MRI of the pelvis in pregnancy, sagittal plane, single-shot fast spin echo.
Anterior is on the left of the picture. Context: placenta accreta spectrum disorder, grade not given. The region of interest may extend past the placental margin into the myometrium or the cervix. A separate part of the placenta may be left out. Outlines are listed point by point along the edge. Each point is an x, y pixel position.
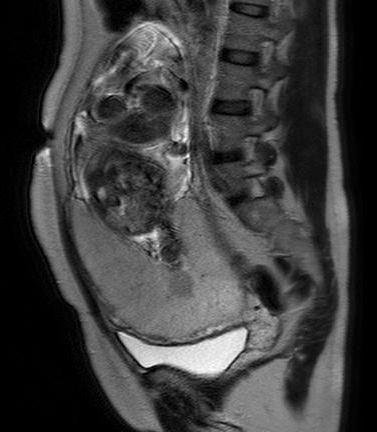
Position of the placental region of interest: outline 75,198 102,227 174,270 187,264 184,246 172,231 176,204 207,201 241,286 238,320 198,340 167,344 117,322 74,241 65,208.
- The region fills about 9% of the picture.